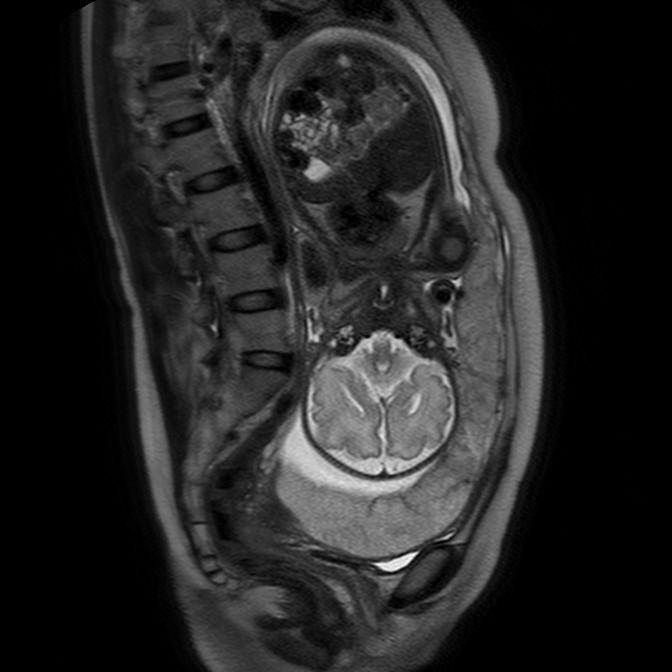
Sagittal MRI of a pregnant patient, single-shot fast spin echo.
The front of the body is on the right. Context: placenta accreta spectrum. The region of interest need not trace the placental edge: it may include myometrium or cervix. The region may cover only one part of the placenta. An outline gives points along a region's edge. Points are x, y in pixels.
The placental region of interest spans about 55% of the picture's height.
Position of the placental region of interest: outline 472,181 473,262 460,313 461,409 447,459 398,499 336,499 308,487 274,448 241,528 271,545 323,545 388,560 418,551 459,521 487,466 509,365 503,238.